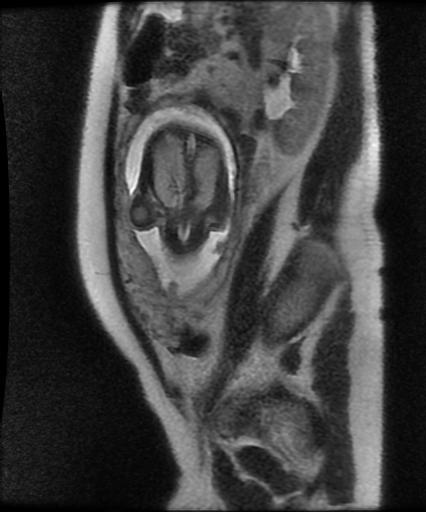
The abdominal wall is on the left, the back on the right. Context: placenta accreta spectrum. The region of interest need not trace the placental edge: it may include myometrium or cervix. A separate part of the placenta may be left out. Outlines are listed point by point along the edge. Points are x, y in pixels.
MRI of the pelvis in pregnancy, sagittal plane, single-shot turbo spin echo (ssh-TSE), slices from one side toward the other.
Image 1: placental region of interest, outline 122,175 129,195 129,223 133,238 155,267 159,287 169,299 193,294 206,278 225,268 209,298 186,322 164,329 140,311 127,283 117,244 117,200.
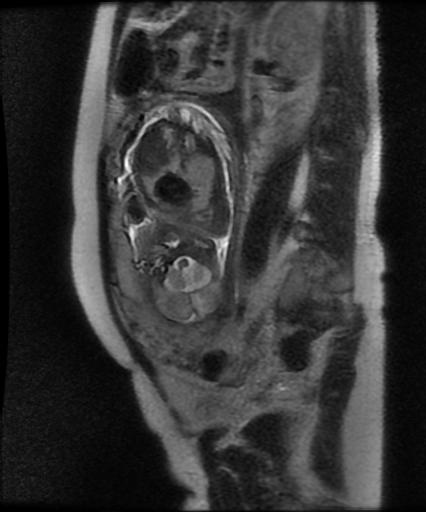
Image 2: region of interest, outline 116,220 137,286 155,310 173,321 189,323 218,313 201,352 188,361 171,362 155,355 129,325 111,283.
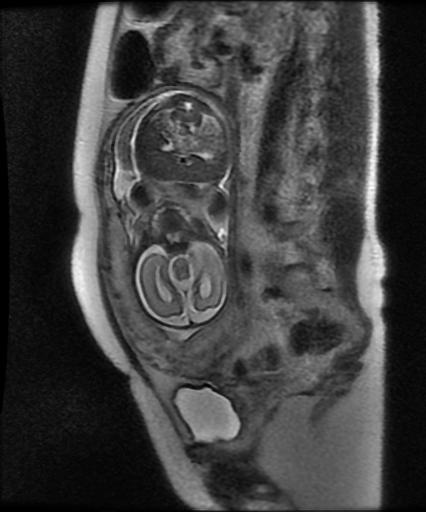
Image 3: region of interest, outline 106,192 116,208 124,237 131,294 143,318 165,336 185,340 212,327 234,293 236,277 242,305 242,334 211,374 201,378 190,376 148,358 121,320 108,286 104,228.
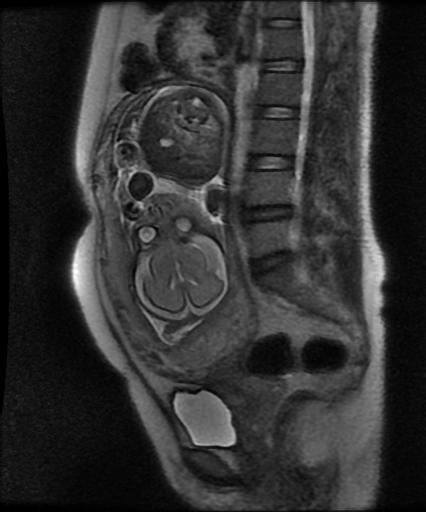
Image 4: region of interest, outline 108,167 133,291 149,330 158,341 180,343 192,339 208,328 221,311 230,290 232,274 226,246 230,220 250,296 251,326 244,347 204,378 179,379 153,372 125,334 103,270 105,217 99,194.
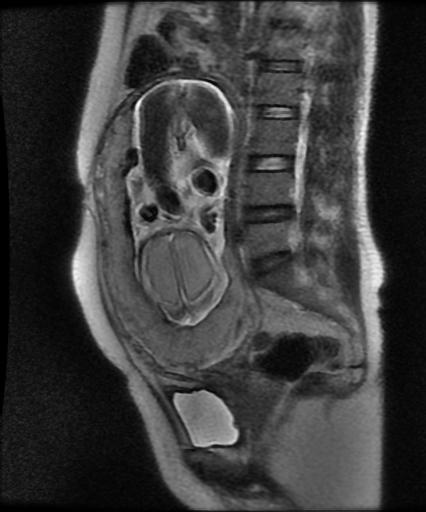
Image 5: region of interest, outline 128,113 121,169 124,227 132,274 144,298 179,328 201,325 221,304 229,287 224,257 229,221 238,263 259,303 255,332 241,356 222,374 186,379 169,373 134,346 109,298 96,180 111,139.
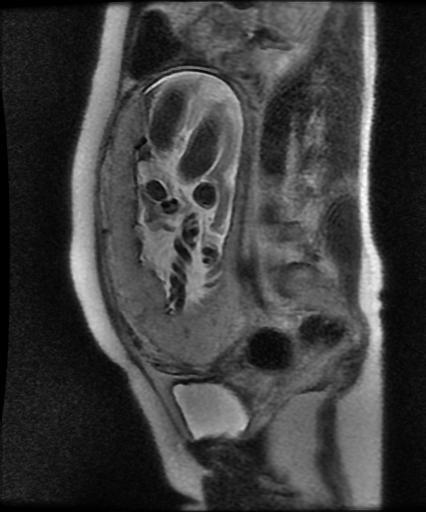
Image 6: region of interest, outline 138,101 138,134 131,154 135,234 141,260 161,285 162,306 179,317 216,289 237,211 245,317 235,340 200,373 164,371 137,347 107,271 103,174 113,144.
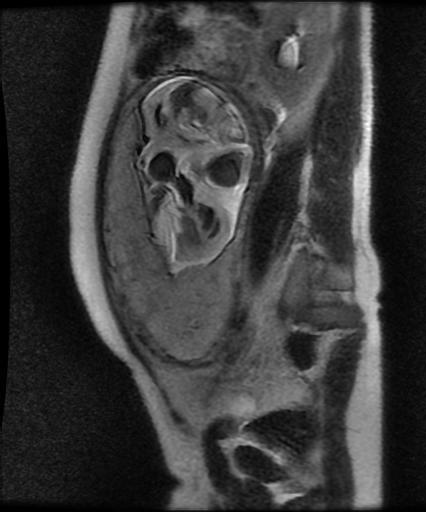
Image 7: region of interest, outline 132,108 135,181 160,265 186,273 219,261 235,241 242,244 227,334 209,362 162,357 138,332 105,266 104,190 113,145.
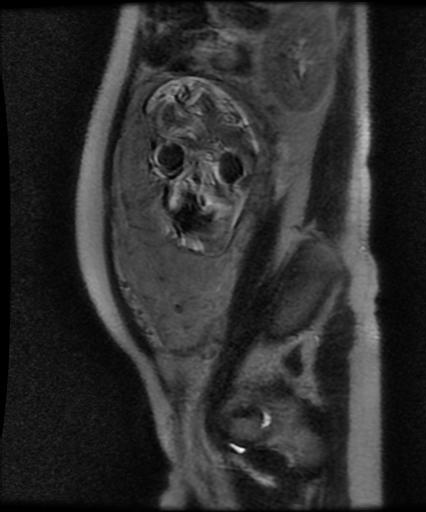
Image 8: region of interest, outline 142,97 148,139 146,166 149,175 158,180 160,222 167,245 211,262 257,210 216,327 197,350 173,355 144,339 126,307 114,263 115,161 120,139.
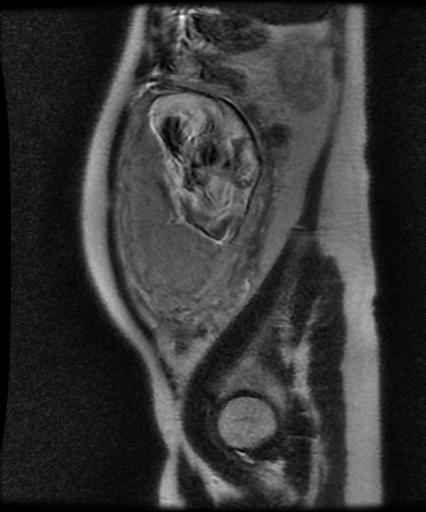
Image 9: region of interest, outline 145,118 157,149 158,178 170,226 220,250 247,215 257,211 227,297 211,318 184,319 159,310 139,292 128,266 121,229 121,164 128,142.
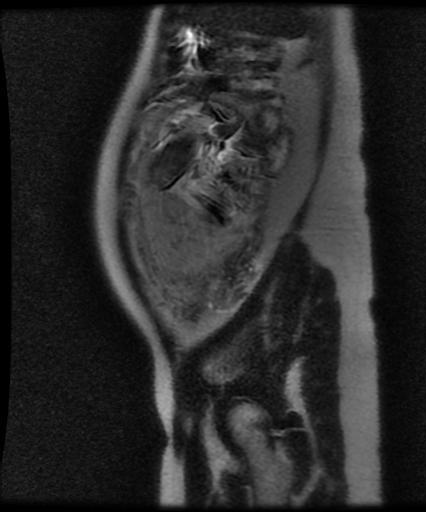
Image 10: region of interest, outline 143,182 209,222 242,222 262,210 257,244 244,267 197,311 178,306 141,259.